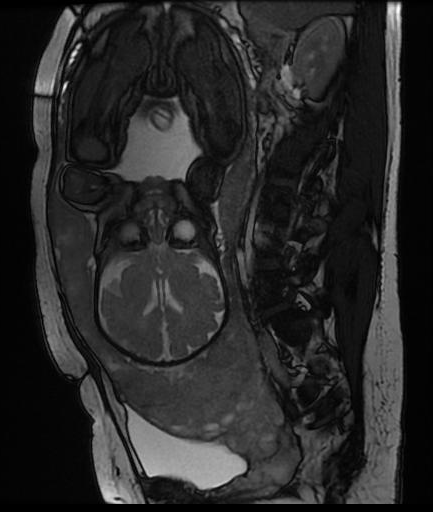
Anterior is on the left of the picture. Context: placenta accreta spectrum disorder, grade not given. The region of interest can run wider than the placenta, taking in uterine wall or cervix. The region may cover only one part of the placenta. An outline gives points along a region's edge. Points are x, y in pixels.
Sagittal MRI of a pregnant patient, BTFE (balanced gradient echo).
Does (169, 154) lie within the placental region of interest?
No.
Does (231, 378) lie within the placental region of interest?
Yes.
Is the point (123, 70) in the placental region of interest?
No, it lies outside the region.
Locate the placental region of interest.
Placental region of interest: outline 55,192 76,206 92,243 95,328 140,369 185,374 214,348 225,334 232,272 274,399 266,438 236,452 224,436 172,433 120,400 105,362 78,333 62,295 50,220.